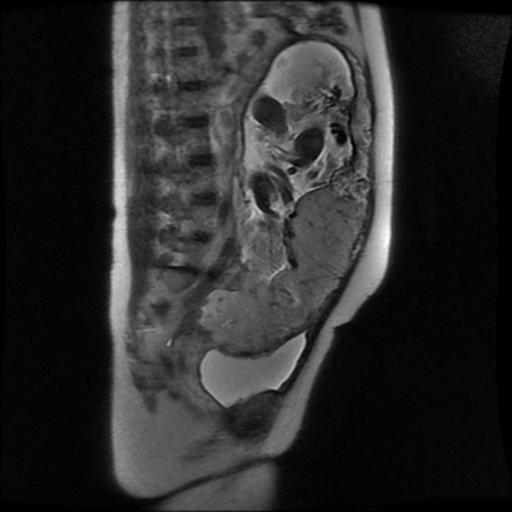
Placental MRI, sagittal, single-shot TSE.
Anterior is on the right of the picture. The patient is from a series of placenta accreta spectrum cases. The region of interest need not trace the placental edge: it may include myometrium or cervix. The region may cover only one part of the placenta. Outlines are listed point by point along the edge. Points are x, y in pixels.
Measurements: The region of interest for placenta accreta fills about 6% of the picture.
Region of interest for placenta accreta: outline 358,174 303,198 294,220 300,260 266,288 241,263 235,235 179,332 230,356 264,357 310,327 363,235 367,193.